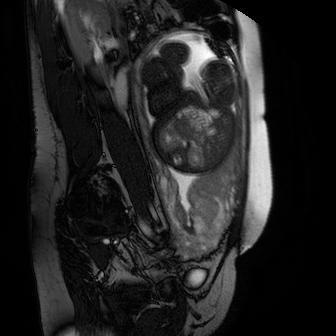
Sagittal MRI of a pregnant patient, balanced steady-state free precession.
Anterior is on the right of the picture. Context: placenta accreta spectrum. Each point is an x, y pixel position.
Position of the fetal limb: (222, 82) and (172, 95).
Position of the gluteal muscle: (82, 153).
Position of the subcutaneous fat: (256, 174) and (57, 182).
Position of the hip bone: (110, 207).
Position of the placenta: (207, 211).